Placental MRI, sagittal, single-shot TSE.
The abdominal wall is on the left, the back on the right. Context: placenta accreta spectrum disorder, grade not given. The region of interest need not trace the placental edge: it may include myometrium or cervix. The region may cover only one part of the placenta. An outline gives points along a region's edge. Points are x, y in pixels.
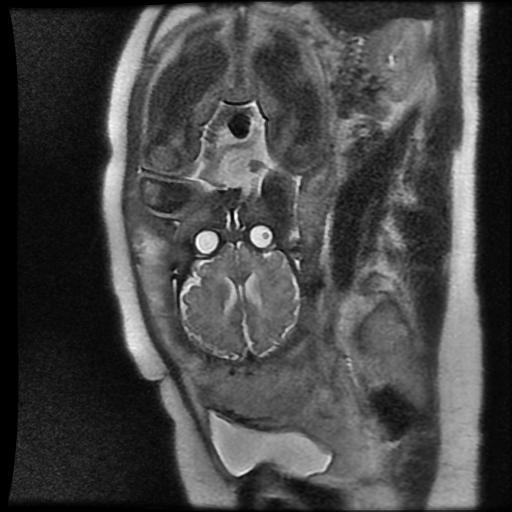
- The region of interest for placenta accreta fills about 7% of the picture.
Region of interest for placenta accreta: outline (333, 157) (318, 257) (319, 286) (332, 333) (332, 375) (320, 402) (306, 422) (290, 427) (247, 422) (205, 407) (195, 382) (177, 362) (152, 318) (129, 239) (127, 199) (137, 201) (161, 224) (173, 228) (175, 313) (195, 352) (234, 369) (255, 369) (277, 362) (294, 343) (301, 315) (299, 190) (310, 170).